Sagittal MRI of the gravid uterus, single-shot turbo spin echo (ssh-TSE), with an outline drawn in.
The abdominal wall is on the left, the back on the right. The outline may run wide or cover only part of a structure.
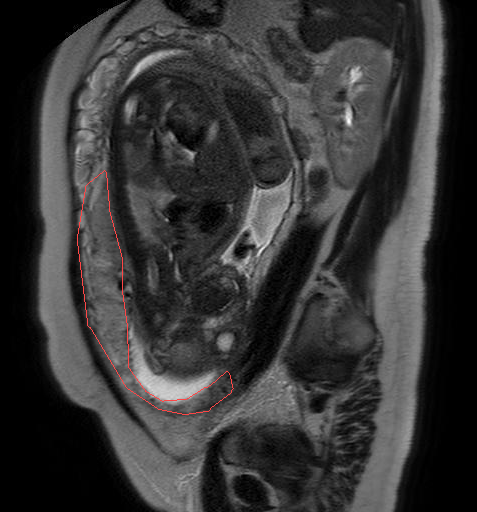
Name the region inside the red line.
The placenta accreta region of interest. From top to bottom the region covers roughly 45% of the picture. At its thickest the region measures about 15% of its long extent.